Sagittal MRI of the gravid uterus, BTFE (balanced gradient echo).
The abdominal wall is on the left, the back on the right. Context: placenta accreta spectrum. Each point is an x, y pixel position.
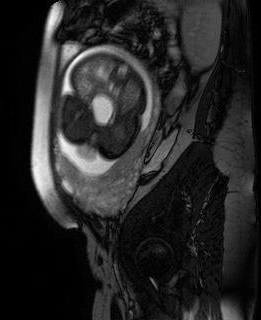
Maternal kidney: (199, 28).
Fetal trunk: (89, 85).
Gluteal muscle: (230, 138).
Myometrium: (140, 146).
Amniotic fluid: (88, 161).
Hip bone: (202, 166).
Placenta: (117, 173).
Femoral head: (171, 262).